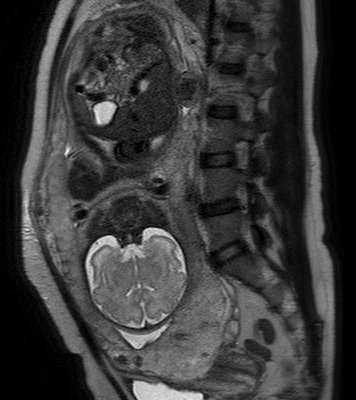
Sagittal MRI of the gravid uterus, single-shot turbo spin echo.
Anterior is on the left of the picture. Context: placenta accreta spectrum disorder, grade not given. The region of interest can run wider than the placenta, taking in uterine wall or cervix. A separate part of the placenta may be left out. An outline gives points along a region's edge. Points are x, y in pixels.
- The placental region of interest spans about 70% of the picture's height.
Position of the placental region of interest: outline (195, 111) (197, 131) (189, 156) (188, 214) (205, 262) (234, 286) (239, 329) (232, 345) (253, 356) (260, 365) (252, 393) (215, 393) (189, 384) (130, 373) (111, 364) (64, 288) (36, 227) (34, 206) (39, 178) (54, 148) (61, 152) (63, 203) (77, 238) (89, 300) (101, 319) (128, 348) (149, 346) (183, 311) (196, 281) (196, 271) (172, 207) (167, 175) (168, 160).